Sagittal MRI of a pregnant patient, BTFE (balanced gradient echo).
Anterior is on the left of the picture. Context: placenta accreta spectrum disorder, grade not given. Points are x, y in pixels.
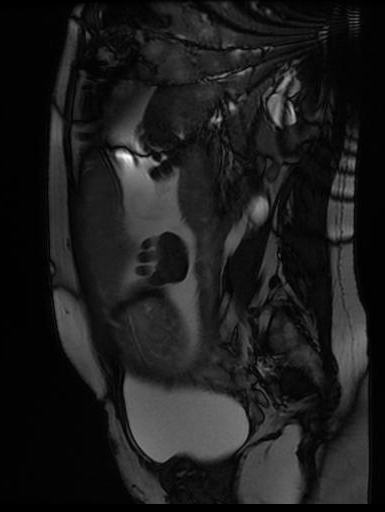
Maternal bowel: (215, 64).
Placenta: (94, 165) and (101, 235).
Amniotic fluid: (135, 172).
Paraspinal muscle: (304, 251).
Iliopsoas muscle: (240, 279).
Maternal bladder: (208, 425).